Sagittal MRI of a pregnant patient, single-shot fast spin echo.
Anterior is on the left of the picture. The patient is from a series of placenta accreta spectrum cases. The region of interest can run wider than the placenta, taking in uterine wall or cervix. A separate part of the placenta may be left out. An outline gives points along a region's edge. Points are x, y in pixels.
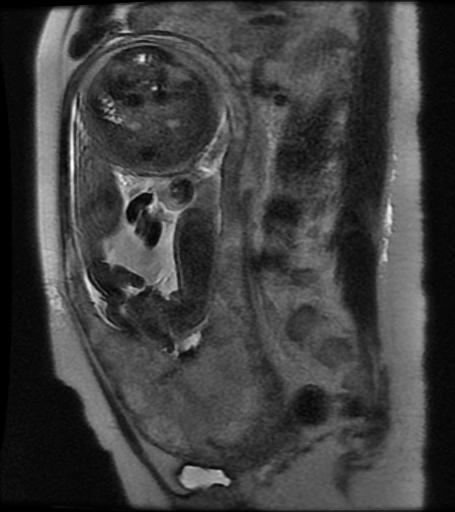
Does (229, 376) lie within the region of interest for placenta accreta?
Yes, it is inside.
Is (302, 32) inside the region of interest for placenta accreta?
No.
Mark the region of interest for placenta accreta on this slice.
Region of interest for placenta accreta: outline (230, 147) (238, 147) (235, 202) (245, 298) (256, 340) (282, 404) (277, 445) (251, 461) (189, 456) (163, 448) (136, 428) (111, 388) (72, 297) (70, 257) (108, 330) (177, 363) (196, 356) (222, 251) (226, 225) (222, 184).